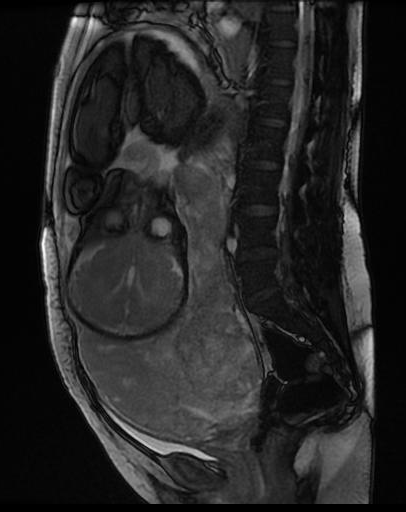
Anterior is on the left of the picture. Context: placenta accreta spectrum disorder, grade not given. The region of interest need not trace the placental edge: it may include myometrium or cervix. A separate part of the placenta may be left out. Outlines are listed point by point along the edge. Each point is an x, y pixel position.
MRI of the pelvis in pregnancy, sagittal plane, balanced SSFP.
The placental region of interest spans about 55% of the picture's height. It is at most about 40% as thick as it is long.
Placental region of interest: outline 175,160 204,162 224,180 230,263 261,366 257,409 242,447 168,441 127,422 97,393 79,349 78,328 142,345 169,334 183,318 192,289 190,238 174,203.